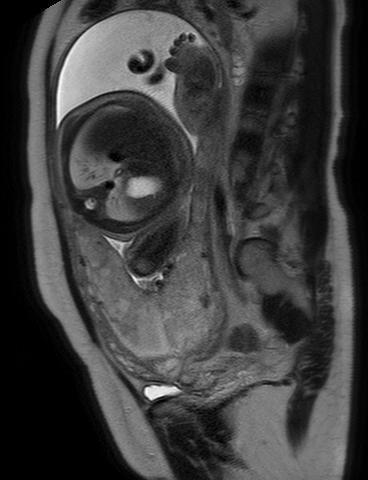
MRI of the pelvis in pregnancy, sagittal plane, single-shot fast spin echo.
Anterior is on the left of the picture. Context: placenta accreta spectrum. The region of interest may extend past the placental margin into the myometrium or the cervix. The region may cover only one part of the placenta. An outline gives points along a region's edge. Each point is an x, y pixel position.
{"region of interest for placenta accreta": "outline 217,126 209,241 224,323 211,351 183,376 144,379 121,366 93,321 73,275 69,217 89,225 118,254 140,291 163,288 189,225 200,142"}
The region spans about 55% of the picture's height. It fills about 10% of the picture.